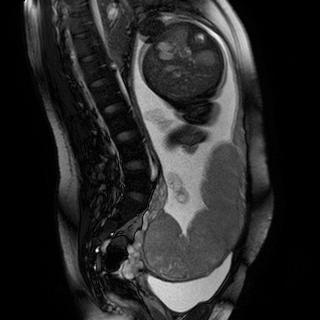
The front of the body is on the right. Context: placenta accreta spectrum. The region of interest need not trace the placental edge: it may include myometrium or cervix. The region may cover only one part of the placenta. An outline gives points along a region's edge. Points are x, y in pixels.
Sagittal MRI of the gravid uterus, balanced turbo field echo.
The placental region of interest fills about 8% of the picture.
{"placental region of interest": "outline (228, 144) (218, 144) (211, 156) (201, 186) (211, 207) (195, 218) (189, 237) (179, 234) (172, 217) (149, 207) (130, 245) (122, 275) (132, 277) (144, 270) (166, 279) (193, 279) (211, 272) (232, 252) (245, 217) (247, 185) (240, 155)"}